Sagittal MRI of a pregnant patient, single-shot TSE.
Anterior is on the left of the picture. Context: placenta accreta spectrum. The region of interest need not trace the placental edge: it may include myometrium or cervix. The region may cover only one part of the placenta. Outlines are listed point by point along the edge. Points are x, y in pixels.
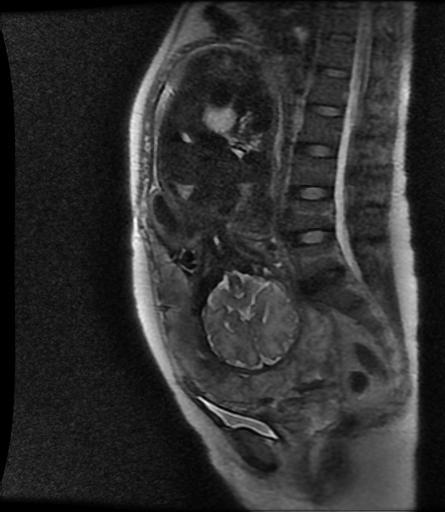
Region of interest for placenta accreta: outline 147,232 156,237 186,281 209,360 224,371 257,380 286,367 301,340 310,305 327,318 334,331 334,403 328,423 314,429 280,427 225,410 199,394 170,342.
The region fills about 5% of the picture. From top to bottom the region covers roughly 40% of the picture.